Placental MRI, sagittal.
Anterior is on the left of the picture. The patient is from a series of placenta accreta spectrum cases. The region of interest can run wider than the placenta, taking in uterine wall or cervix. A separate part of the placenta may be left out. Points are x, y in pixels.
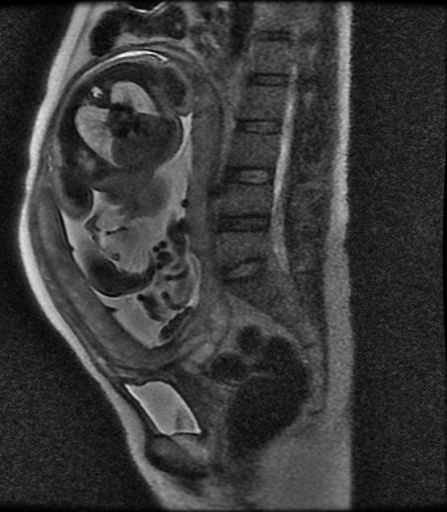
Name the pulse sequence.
Single-shot fast spin echo.
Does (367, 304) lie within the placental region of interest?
No, it is outside.
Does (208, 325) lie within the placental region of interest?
Yes.